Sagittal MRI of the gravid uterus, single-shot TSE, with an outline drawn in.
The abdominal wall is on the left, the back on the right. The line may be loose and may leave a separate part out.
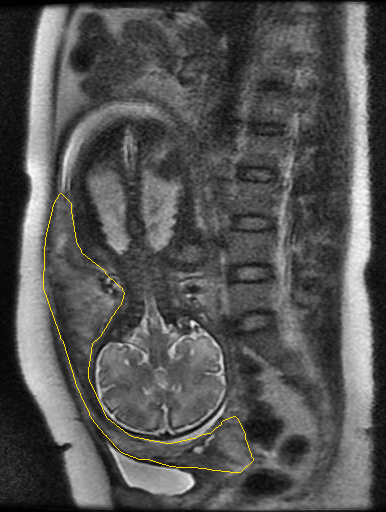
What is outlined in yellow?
The placental region of interest. It spans about 55% of the picture's height. At its thickest the region measures about 20% of its long extent.